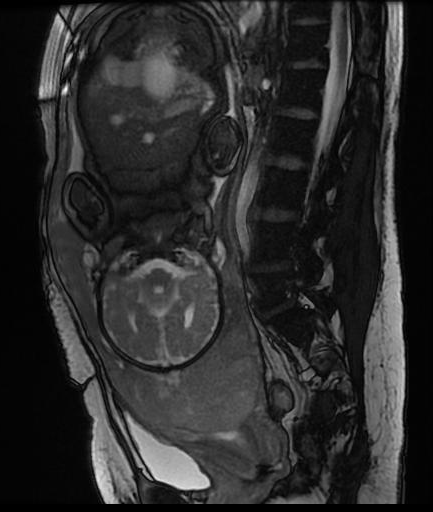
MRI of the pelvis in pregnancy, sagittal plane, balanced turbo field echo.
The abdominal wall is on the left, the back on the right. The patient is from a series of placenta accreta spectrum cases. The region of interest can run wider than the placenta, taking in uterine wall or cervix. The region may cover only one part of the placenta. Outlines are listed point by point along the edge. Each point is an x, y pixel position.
Position of the placenta accreta region of interest: outline (69, 226) (82, 242) (88, 303) (98, 331) (139, 373) (171, 377) (190, 371) (214, 352) (225, 330) (225, 274) (234, 252) (239, 285) (249, 303) (264, 360) (264, 388) (282, 437) (278, 455) (252, 473) (231, 470) (178, 443) (166, 443) (146, 429) (100, 362) (57, 266) (53, 245) (57, 228).
The region spans about 50% of the picture's height.